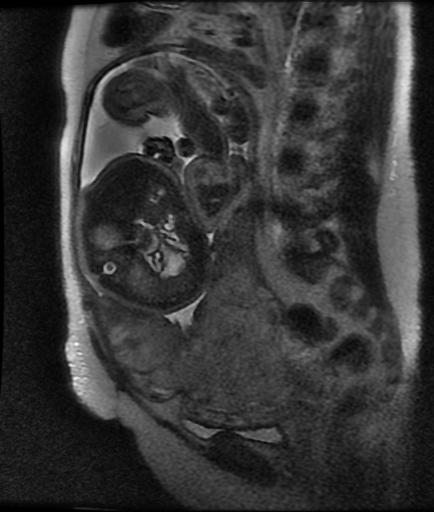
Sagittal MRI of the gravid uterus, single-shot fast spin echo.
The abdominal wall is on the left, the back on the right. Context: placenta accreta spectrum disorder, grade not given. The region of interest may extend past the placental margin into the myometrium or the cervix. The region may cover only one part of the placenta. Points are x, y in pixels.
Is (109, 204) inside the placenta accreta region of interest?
No.
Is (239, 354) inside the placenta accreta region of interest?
Yes, it lies within the region.